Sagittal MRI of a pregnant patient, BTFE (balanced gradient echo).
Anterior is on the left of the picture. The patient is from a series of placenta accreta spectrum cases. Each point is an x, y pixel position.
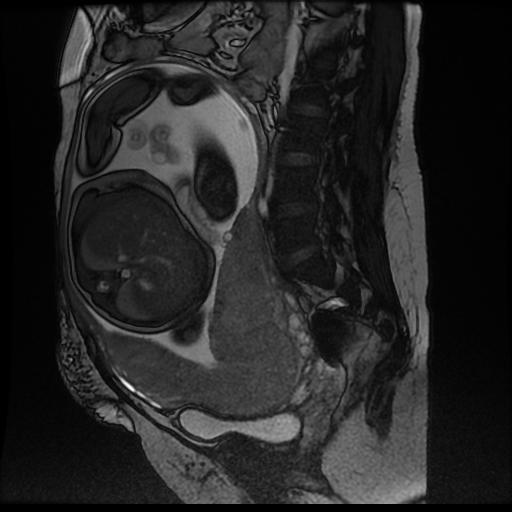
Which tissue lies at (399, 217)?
Subcutaneous fat.
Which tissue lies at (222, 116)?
Amniotic fluid.
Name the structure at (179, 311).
Fetal trunk.
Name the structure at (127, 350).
Placenta.
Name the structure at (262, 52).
Maternal bowel.